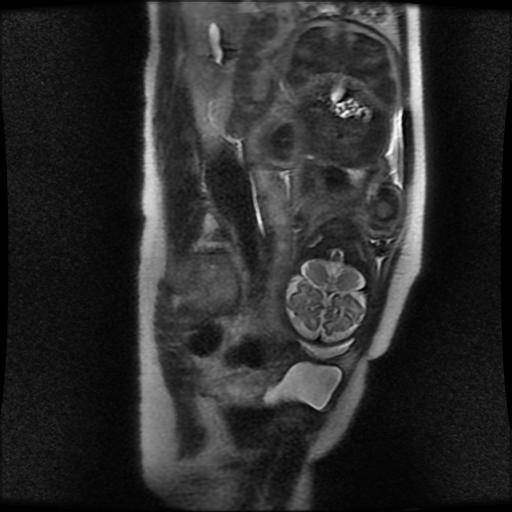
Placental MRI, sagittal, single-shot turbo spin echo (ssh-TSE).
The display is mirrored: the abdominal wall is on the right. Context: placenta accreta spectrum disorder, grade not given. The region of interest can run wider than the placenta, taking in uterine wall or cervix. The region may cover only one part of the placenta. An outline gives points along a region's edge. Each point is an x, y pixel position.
Placental region of interest: outline 277,88 269,116 248,135 247,159 258,201 265,216 267,236 258,311 271,339 285,341 292,339 282,326 276,305 290,252 290,223 282,181 262,162 259,134 259,130 277,112 282,97.
The region fills about 2% of the picture.